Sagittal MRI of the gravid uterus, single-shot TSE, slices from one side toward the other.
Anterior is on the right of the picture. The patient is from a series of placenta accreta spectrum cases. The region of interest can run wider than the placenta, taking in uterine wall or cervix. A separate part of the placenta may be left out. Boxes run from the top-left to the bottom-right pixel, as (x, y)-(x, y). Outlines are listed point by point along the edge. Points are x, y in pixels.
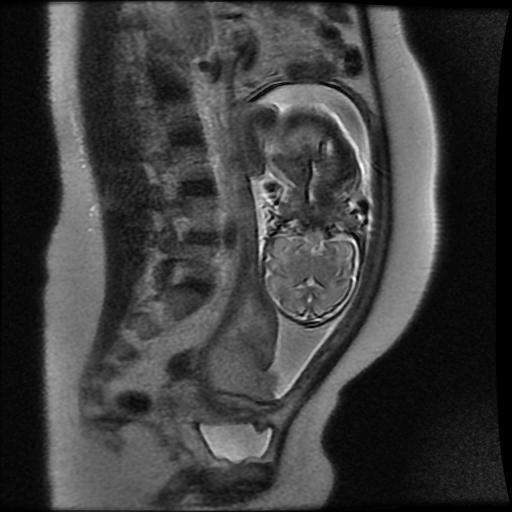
Image 1: region of interest for placenta accreta, outline (247, 244) (200, 383) (220, 416) (257, 418) (277, 407) (260, 372) (271, 361) (275, 319) (253, 280) (257, 253).
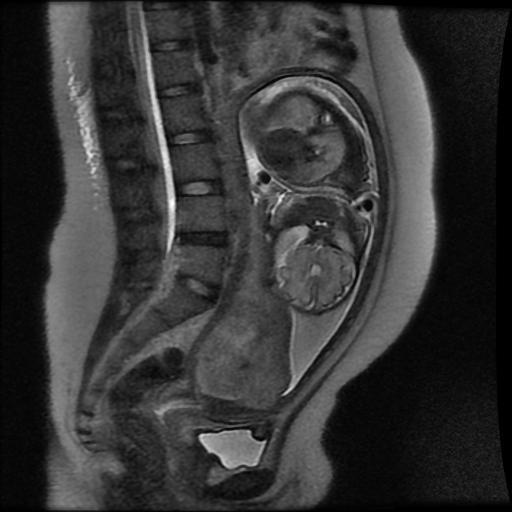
Image 2: region of interest, outline (243, 198) (234, 206) (239, 242) (232, 279) (217, 312) (190, 351) (185, 375) (143, 398) (144, 412) (169, 440) (199, 424) (251, 421) (267, 413) (288, 385) (289, 322) (261, 288) (250, 203).
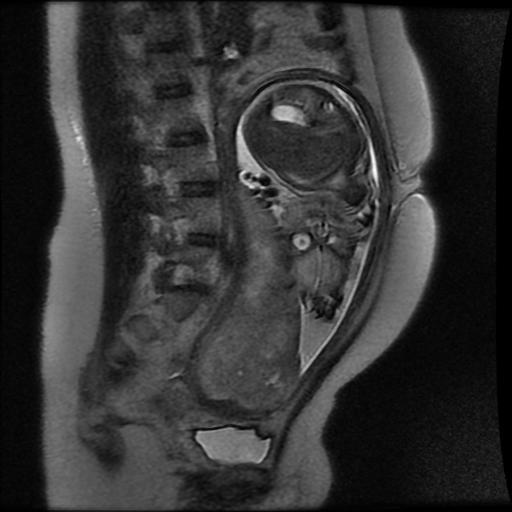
Image 3: region of interest, outline (231, 181) (239, 232) (232, 277) (182, 372) (201, 406) (228, 419) (281, 408) (299, 365) (296, 295) (277, 225) (261, 201).
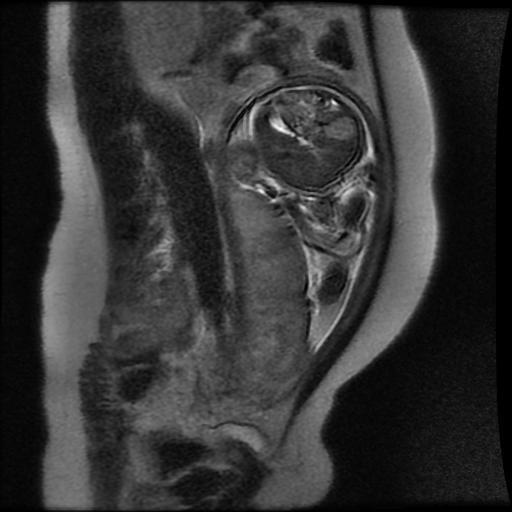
Image 4: region of interest, box (221, 185)-(307, 404).
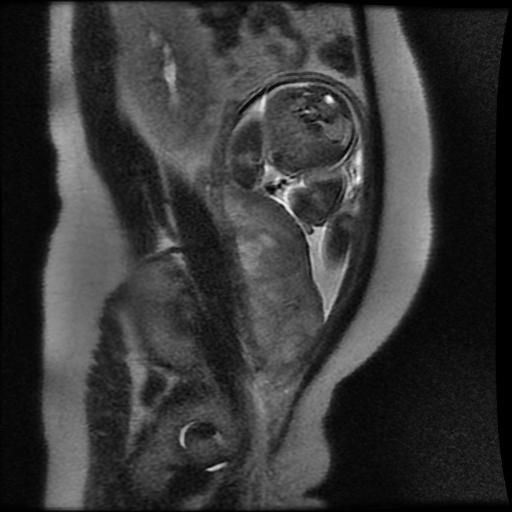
Image 5: region of interest, box (211, 182)-(323, 381).
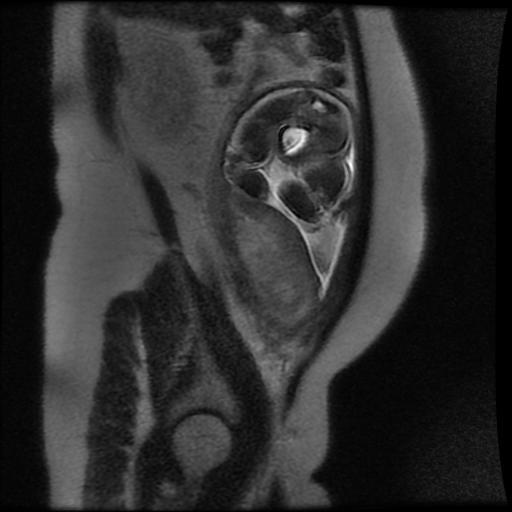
Image 6: region of interest, outline (209, 183) (231, 280) (264, 341) (284, 341) (313, 314) (317, 299) (300, 234) (283, 218).